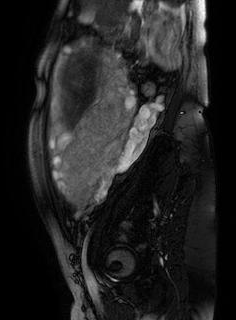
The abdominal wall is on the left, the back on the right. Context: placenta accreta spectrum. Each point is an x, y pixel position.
Placental MRI, sagittal, BTFE (balanced gradient echo).
Placenta: (106, 121).
Hip bone: (186, 124).
Hip or thigh muscle: (142, 300).